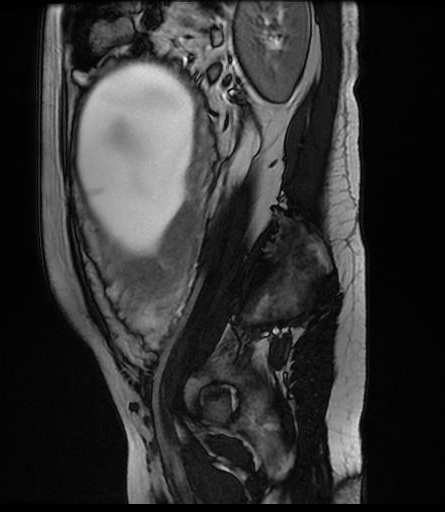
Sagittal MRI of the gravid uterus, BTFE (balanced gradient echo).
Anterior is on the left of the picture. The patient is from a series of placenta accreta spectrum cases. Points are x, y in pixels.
Position of the maternal kidney: (274, 71).
Position of the amniotic fluid: (167, 124) and (162, 173).
Position of the paraspinal muscle: (307, 156).
Position of the placenta: (178, 265) and (147, 319).
Position of the hip bone: (300, 267).
Position of the gluteal muscle: (313, 357) and (311, 472).